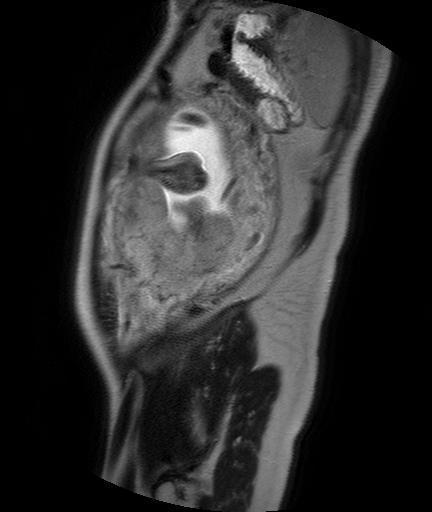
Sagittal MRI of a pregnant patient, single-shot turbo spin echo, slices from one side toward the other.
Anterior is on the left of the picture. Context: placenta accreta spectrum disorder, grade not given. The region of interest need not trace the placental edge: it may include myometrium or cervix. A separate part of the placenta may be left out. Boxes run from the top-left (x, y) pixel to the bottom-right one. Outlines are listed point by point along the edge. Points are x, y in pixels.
Image 1: placenta accreta region of interest, box (113, 177) to (232, 311).
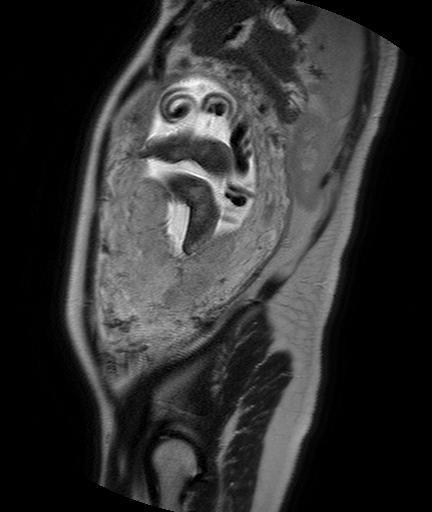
Image 2: region of interest, outline 126,153 132,173 157,187 174,258 187,260 236,234 208,314 185,345 167,356 129,359 109,350 95,306 102,205.
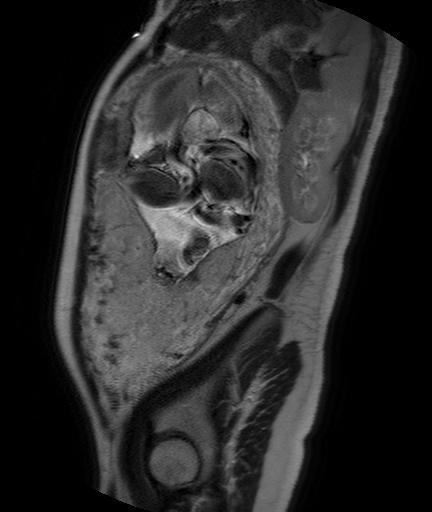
Image 3: region of interest, outline 100,174 138,206 154,272 167,281 183,280 214,251 245,235 214,331 189,361 132,397 104,389 81,332 92,194.
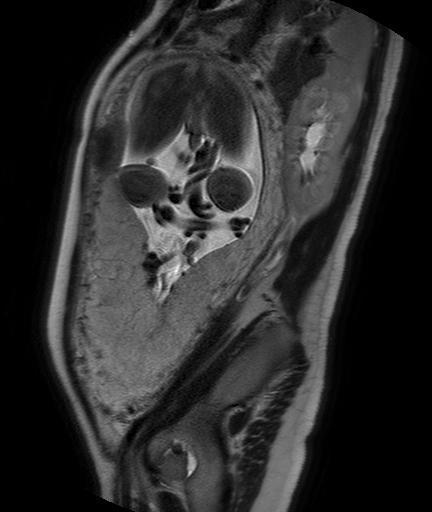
Image 4: region of interest, outline 111,171 141,229 144,283 159,310 204,259 243,238 238,266 194,345 150,406 127,420 100,412 75,375 84,214 95,182.
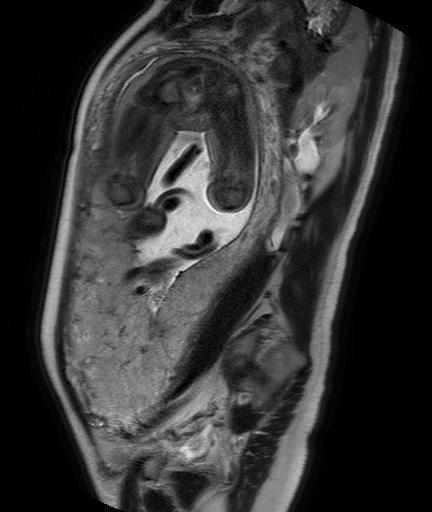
Image 5: region of interest, outline 100,170 131,250 126,280 148,316 160,313 186,268 234,243 245,229 228,280 190,332 150,415 127,434 100,426 85,412 67,372 81,200.
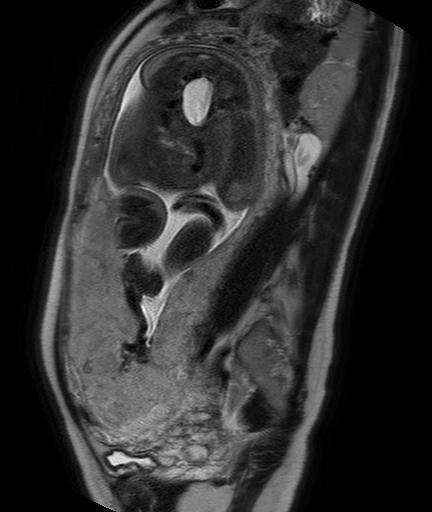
Image 6: region of interest, outline 104,175 111,240 144,357 174,286 250,222 228,249 197,339 196,359 212,375 213,407 224,430 211,458 162,465 152,454 131,454 92,430 73,388 66,361 73,272.
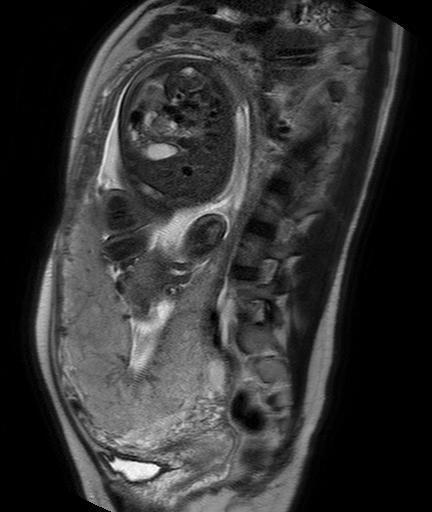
Image 7: region of interest, outline 89,197 104,267 124,311 127,370 137,378 155,359 196,271 224,247 202,331 204,350 221,358 219,406 231,438 210,469 139,458 96,440 63,386 59,274.
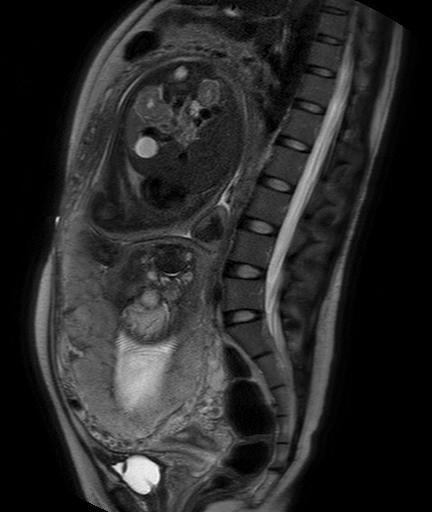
Image 8: region of interest, outline 71,229 100,264 103,289 114,312 114,391 120,409 139,409 156,398 201,307 204,311 209,321 214,389 233,433 218,461 201,470 117,449 94,436 66,394 55,348 62,300 62,248 65,233.
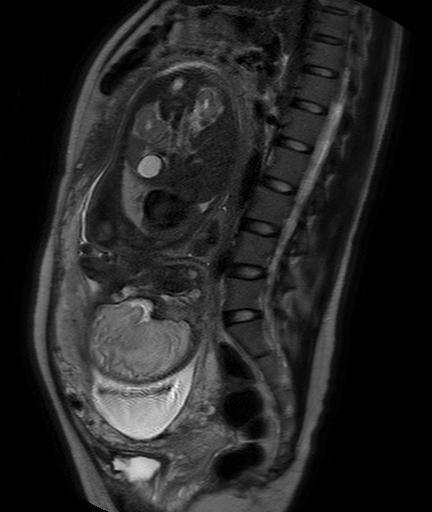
Image 9: region of interest, box (55, 208) to (91, 398).